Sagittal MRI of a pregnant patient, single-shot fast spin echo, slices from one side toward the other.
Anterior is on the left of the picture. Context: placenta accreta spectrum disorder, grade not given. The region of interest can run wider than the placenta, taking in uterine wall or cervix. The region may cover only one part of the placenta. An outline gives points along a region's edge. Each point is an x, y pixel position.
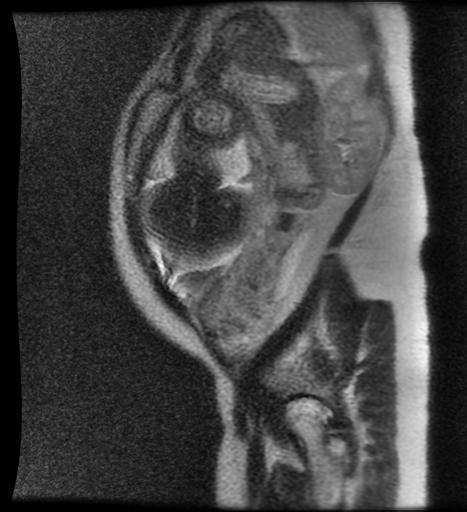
Image 1: placental region of interest, outline (257, 133) (273, 168) (281, 234) (278, 281) (258, 329) (236, 341) (206, 337) (185, 313) (175, 279) (226, 265) (250, 241) (257, 216).
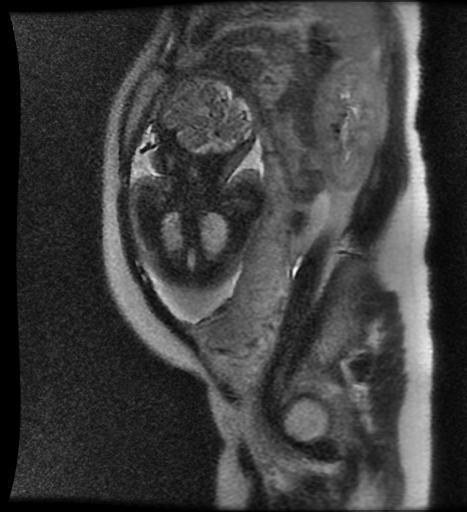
Image 2: region of interest, outline (266, 126) (290, 181) (293, 231) (288, 292) (262, 363) (232, 364) (201, 348) (188, 329) (219, 310) (269, 221).
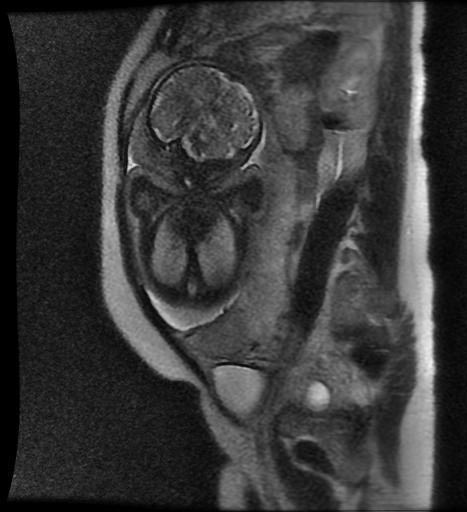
Image 3: region of interest, outline (269, 114) (299, 173) (283, 271) (291, 288) (285, 338) (272, 359) (228, 359) (196, 352) (182, 338) (217, 322) (242, 294) (258, 241) (258, 225) (269, 216).
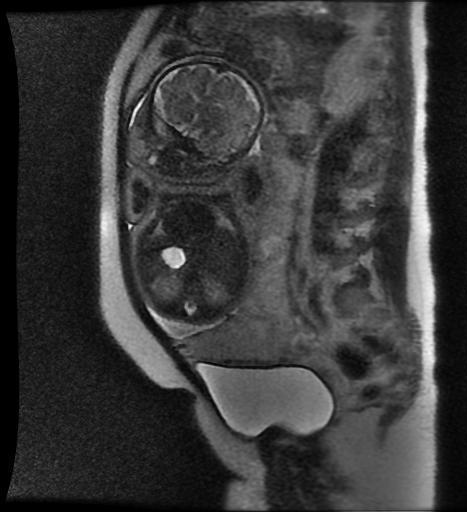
Image 4: region of interest, outline (275, 115) (304, 174) (292, 267) (295, 298) (315, 330) (315, 351) (312, 357) (290, 362) (226, 365) (199, 358) (177, 341) (219, 327) (247, 294) (254, 269) (253, 215) (275, 187) (264, 147) (265, 125).
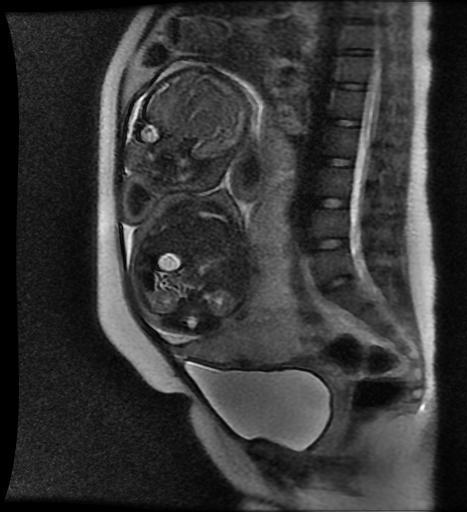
Image 5: region of interest, outline (267, 102) (283, 117) (297, 145) (295, 188) (286, 240) (291, 283) (310, 342) (297, 362) (259, 368) (212, 367) (176, 349) (224, 333) (248, 311) (262, 288) (266, 271) (253, 230) (253, 218) (263, 194) (263, 124).
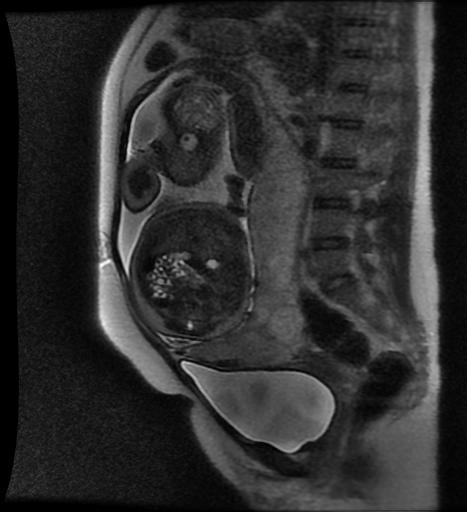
Image 6: region of interest, outline (269, 104) (303, 157) (307, 197) (296, 275) (306, 337) (314, 350) (358, 373) (361, 389) (349, 394) (331, 392) (305, 372) (222, 367) (186, 350) (238, 333) (251, 314) (257, 281) (248, 202) (266, 147).
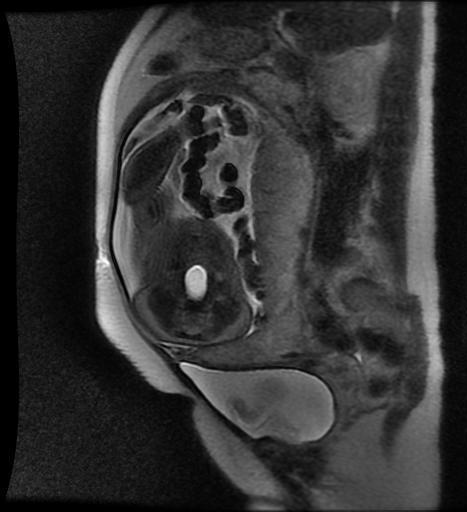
Image 7: region of interest, outline (264, 110) (304, 144) (317, 173) (306, 259) (307, 302) (328, 345) (357, 363) (356, 390) (347, 394) (301, 370) (225, 370) (203, 364) (189, 354) (255, 334) (266, 315) (265, 282) (251, 207) (251, 174).
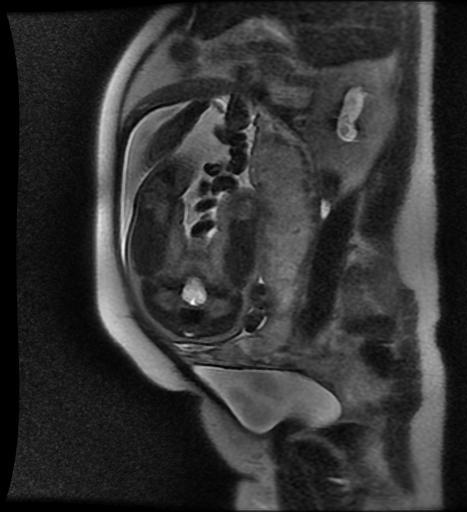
Image 8: region of interest, outline (262, 108) (284, 120) (308, 149) (319, 215) (298, 330) (315, 344) (326, 369) (232, 364) (207, 351) (253, 334) (270, 305) (262, 267) (265, 206) (251, 175).
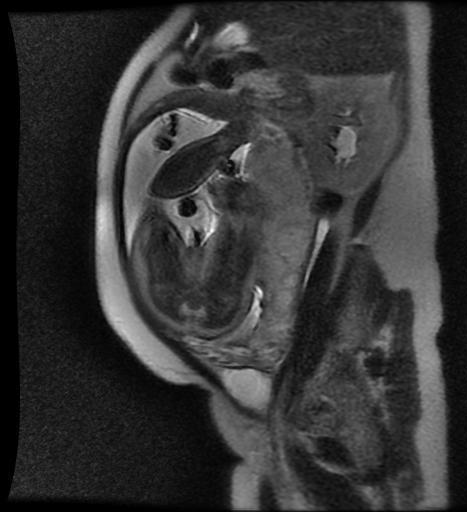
Image 9: region of interest, outline (264, 116) (289, 132) (306, 158) (312, 221) (289, 337) (270, 371) (220, 366) (190, 348) (245, 338) (264, 311) (263, 210) (244, 174).
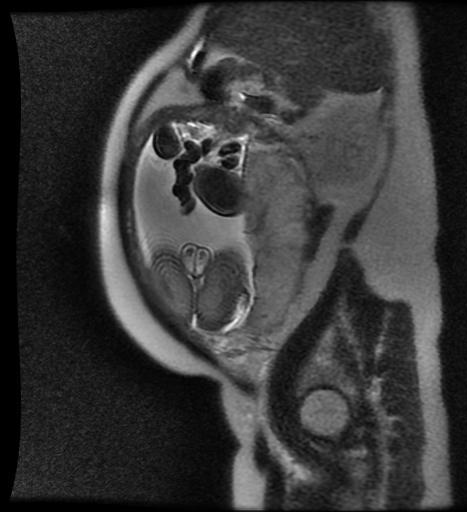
Image 10: region of interest, outline (265, 128) (301, 158) (308, 175) (310, 210) (296, 305) (278, 335) (259, 348) (220, 354) (198, 339) (243, 328) (259, 301) (243, 161) (251, 137).